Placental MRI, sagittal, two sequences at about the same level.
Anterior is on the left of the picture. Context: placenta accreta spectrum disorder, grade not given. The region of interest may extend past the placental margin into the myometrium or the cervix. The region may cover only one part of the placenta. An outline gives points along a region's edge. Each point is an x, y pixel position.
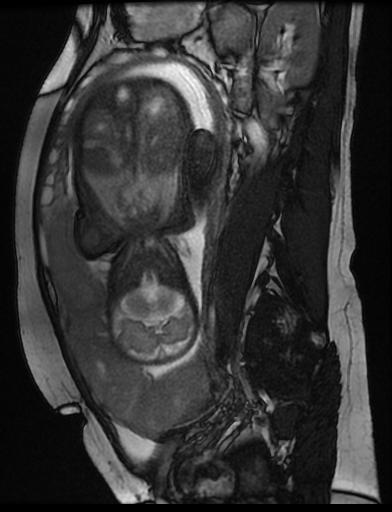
Image 1, balanced SSFP: region of interest for placenta accreta, outline 64,197 73,246 104,290 99,313 107,343 151,379 192,360 204,341 204,410 178,429 149,437 113,419 82,377 50,300 36,231 42,207.
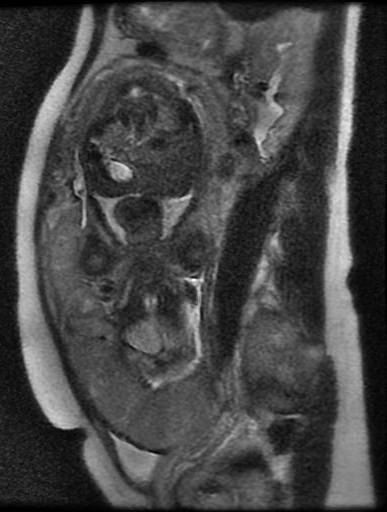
Image 2, single-shot TSE: region of interest, outline 71,196 80,219 77,263 92,284 115,357 154,392 193,375 206,354 221,408 189,452 162,454 127,438 74,375 50,320 37,252 50,213.